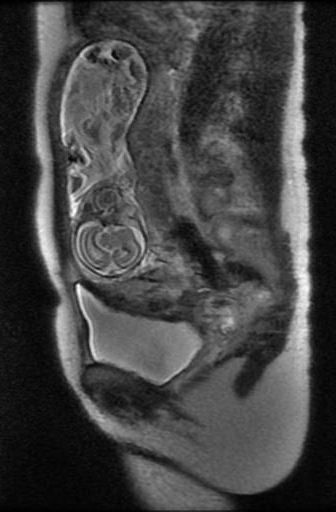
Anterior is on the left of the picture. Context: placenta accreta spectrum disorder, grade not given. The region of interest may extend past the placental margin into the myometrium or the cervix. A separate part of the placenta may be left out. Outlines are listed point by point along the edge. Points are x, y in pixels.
MRI of the pelvis in pregnancy, sagittal plane, single-shot fast spin echo, slices from one side toward the other.
Image 1: placental region of interest, outline 139,194 146,206 169,224 194,271 214,295 191,318 169,322 110,307 80,280 106,287 155,265 156,234.
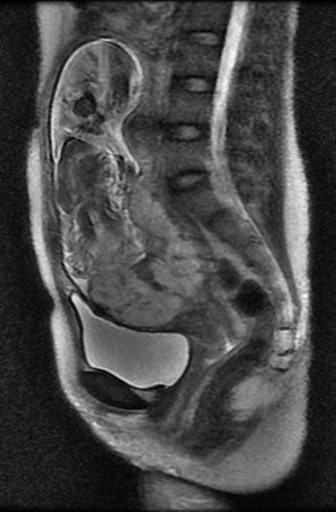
Image 2: region of interest, outline 144,175 158,175 201,228 210,271 240,323 241,337 228,351 208,351 180,332 127,324 91,305 87,283 142,251 129,198 137,176.
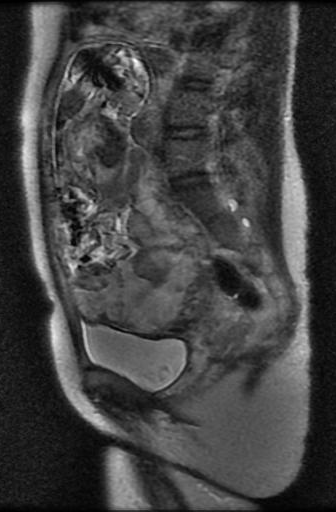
Image 3: region of interest, outline 152,160 177,204 202,230 211,289 242,312 245,332 232,353 216,357 185,336 146,337 89,323 71,294 66,265 103,263 135,249 123,229 125,212.
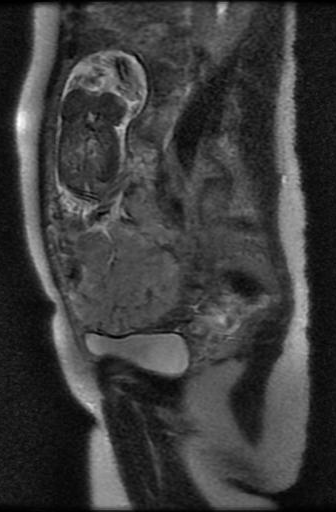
Image 4: region of interest, outline 135,178 149,187 160,211 191,235 222,290 227,307 211,326 108,337 91,333 74,317 55,234 58,229 70,240 97,230 108,239 114,219 133,222 124,193.
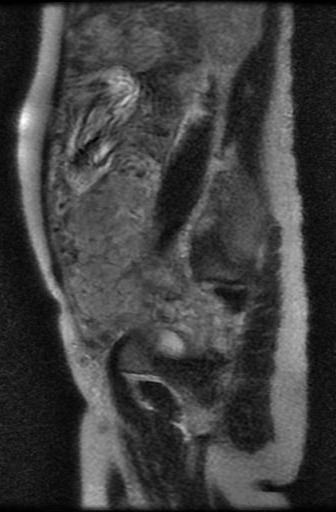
Image 5: region of interest, outline 125,172 151,193 148,243 184,283 182,296 161,321 134,320 95,333 73,305 49,216 56,198 83,195.